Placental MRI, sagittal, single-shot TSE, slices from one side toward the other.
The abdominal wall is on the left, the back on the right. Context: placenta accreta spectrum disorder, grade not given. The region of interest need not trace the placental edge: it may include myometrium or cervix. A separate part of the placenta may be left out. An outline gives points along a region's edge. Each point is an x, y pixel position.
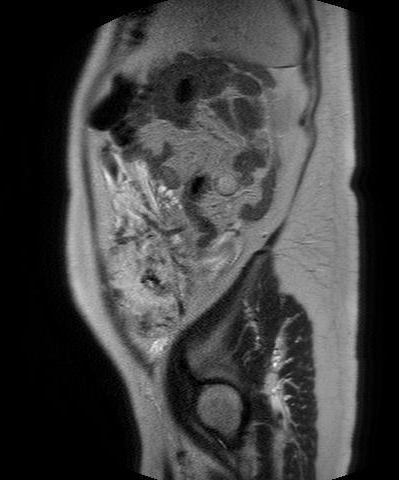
Image 1: placenta accreta region of interest, outline (146, 232) (181, 236) (193, 258) (191, 292) (177, 325) (163, 333) (133, 335) (121, 316) (109, 274) (120, 245).
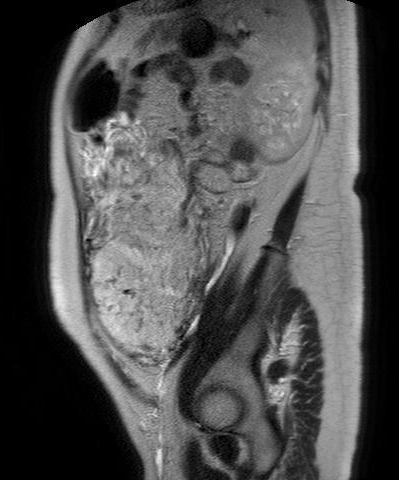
Image 2: region of interest, outline (163, 173) (187, 180) (196, 198) (206, 236) (204, 281) (176, 351) (147, 363) (110, 339) (95, 306) (91, 268) (106, 208) (141, 176).
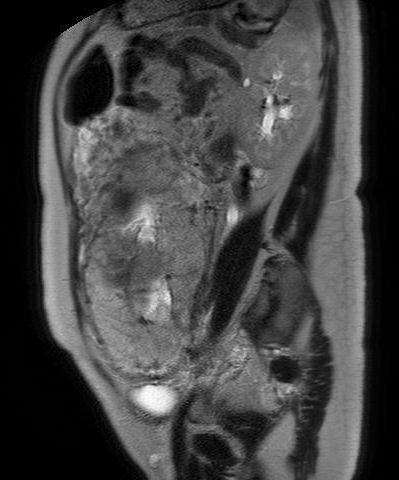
Image 3: region of interest, outline (171, 132) (187, 146) (203, 177) (214, 209) (212, 227) (190, 307) (190, 336) (180, 356) (152, 375) (126, 373) (102, 358) (88, 332) (79, 297) (82, 242) (101, 209) (114, 232) (109, 287) (127, 298) (144, 295) (144, 310) (166, 314) (151, 201) (130, 148).
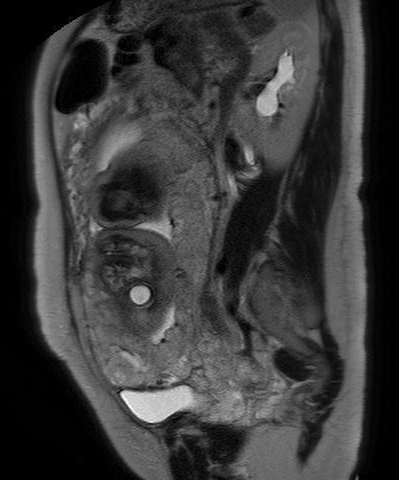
Image 4: region of interest, outline (155, 110) (186, 117) (203, 134) (213, 159) (215, 216) (198, 296) (213, 344) (191, 379) (145, 392) (116, 389) (99, 370) (91, 352) (80, 260) (85, 231) (92, 280) (132, 333) (149, 341) (163, 337) (174, 318) (179, 265) (171, 220) (174, 178) (139, 128) (143, 111).
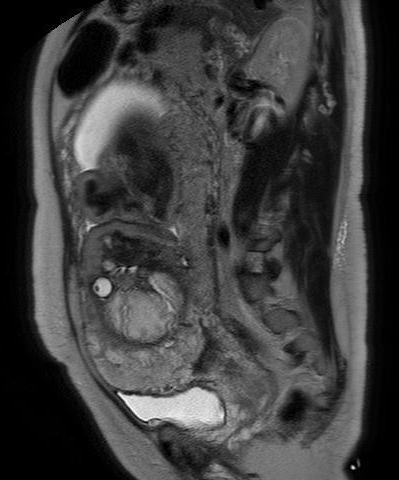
Image 5: region of interest, outline (176, 88) (204, 109) (221, 137) (214, 227) (217, 308) (254, 362) (252, 382) (234, 398) (217, 398) (202, 387) (164, 396) (114, 390) (92, 362) (81, 324) (80, 289) (107, 334) (125, 346) (158, 348) (178, 333) (192, 307) (190, 258) (180, 230) (184, 174).
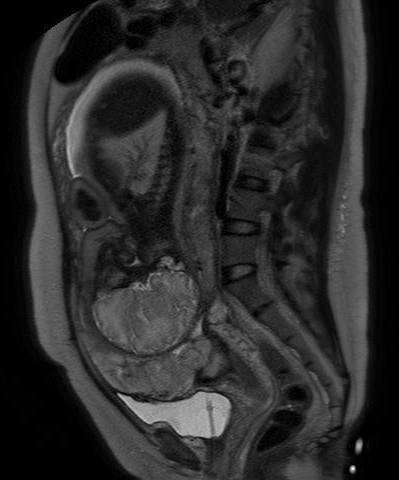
Image 6: region of interest, outline (188, 67) (203, 101) (217, 119) (209, 213) (219, 278) (225, 298) (240, 317) (274, 383) (266, 407) (253, 411) (209, 391) (197, 390) (173, 400) (144, 400) (125, 394) (101, 375) (76, 321) (75, 304) (97, 339) (133, 359) (179, 354) (204, 331) (212, 300) (187, 233) (185, 215) (195, 156) (195, 128) (184, 91) (183, 70).
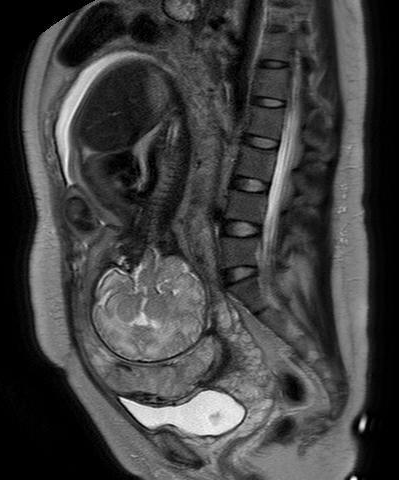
Image 7: region of interest, outline (186, 70) (210, 92) (219, 131) (211, 209) (214, 255) (223, 293) (240, 319) (248, 360) (241, 382) (232, 390) (201, 387) (170, 402) (147, 402) (110, 389) (81, 346) (76, 316) (78, 283) (79, 276) (79, 294) (88, 324) (101, 348) (128, 364) (172, 367) (198, 351) (210, 335) (212, 291) (197, 261) (188, 225) (196, 177) (196, 130).
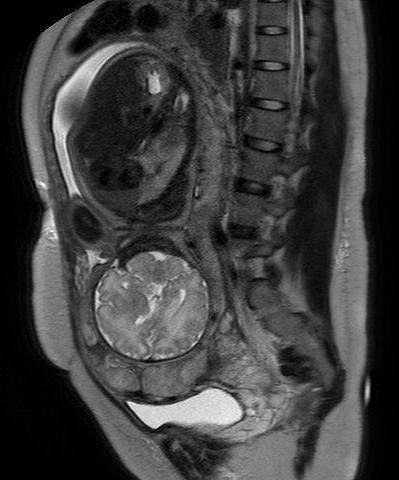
Image 8: region of interest, outline (200, 72) (212, 89) (224, 124) (227, 160) (222, 212) (212, 229) (221, 276) (249, 348) (248, 375) (235, 387) (215, 385) (180, 399) (162, 400) (117, 391) (91, 362) (75, 314) (76, 257) (80, 249) (87, 263) (86, 293) (93, 332) (118, 361) (143, 366) (166, 364) (195, 352) (205, 340) (213, 318) (214, 288) (210, 274) (186, 241) (199, 197) (203, 155) (205, 101).
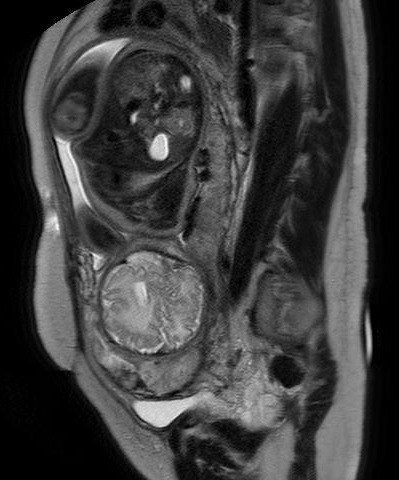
Image 9: region of interest, outline (214, 95) (225, 111) (238, 169) (232, 211) (217, 244) (226, 379) (174, 398) (137, 396) (119, 386) (93, 358) (82, 330) (79, 263) (99, 326) (113, 349) (134, 358) (174, 358) (196, 345) (212, 317) (212, 297) (211, 286) (186, 241) (186, 233) (204, 188).
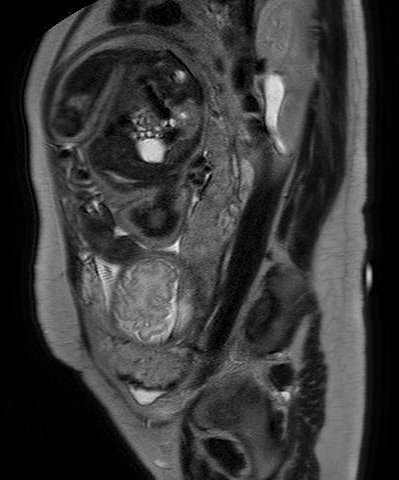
Image 10: region of interest, outline (217, 99) (224, 109) (235, 143) (239, 197) (235, 221) (221, 249) (202, 336) (187, 368) (171, 389) (164, 391) (141, 387) (119, 379) (98, 358) (86, 309) (87, 270) (96, 301) (116, 336) (137, 346) (159, 349) (176, 343) (195, 329) (201, 313) (199, 285) (186, 263) (182, 242) (191, 216) (210, 183) (212, 165) (206, 147).
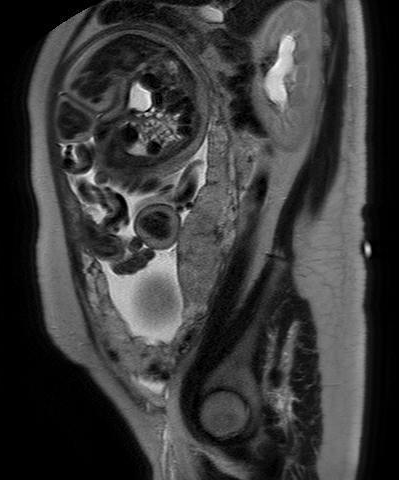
Image 11: region of interest, outline (217, 113) (228, 131) (236, 160) (234, 236) (190, 345) (165, 378) (153, 381) (133, 375) (113, 359) (95, 320) (90, 265) (98, 267) (106, 279) (108, 297) (124, 332) (155, 348) (169, 348) (179, 336) (184, 319) (178, 261) (181, 226) (211, 171) (210, 132).
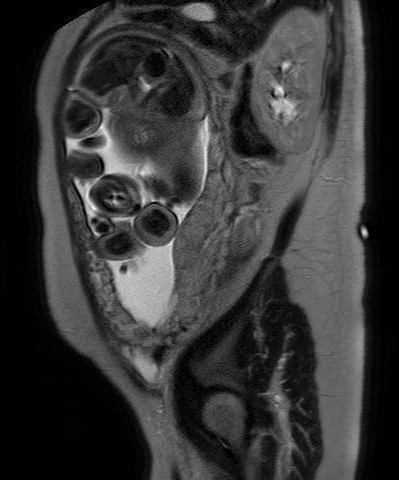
Image 12: region of interest, outline (219, 130) (234, 193) (230, 239) (209, 304) (178, 347) (135, 347) (116, 332) (99, 306) (77, 232) (70, 178) (82, 204) (92, 247) (110, 271) (126, 316) (140, 328) (153, 328) (163, 322) (176, 283) (171, 252) (175, 231) (204, 196).